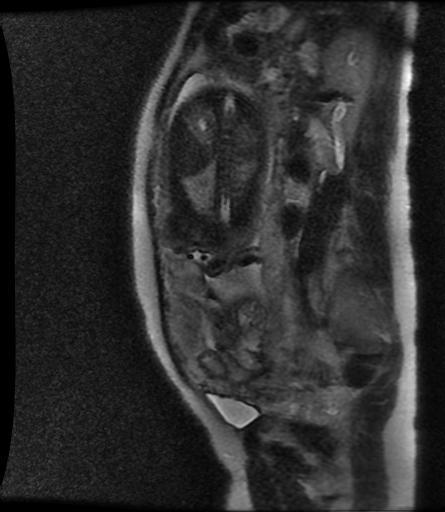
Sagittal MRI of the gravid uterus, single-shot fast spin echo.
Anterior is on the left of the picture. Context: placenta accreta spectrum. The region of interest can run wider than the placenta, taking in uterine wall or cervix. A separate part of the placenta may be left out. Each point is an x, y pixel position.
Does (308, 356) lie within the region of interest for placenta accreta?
Yes, it lies within the region.
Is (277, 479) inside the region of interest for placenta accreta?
No, it lies outside the region.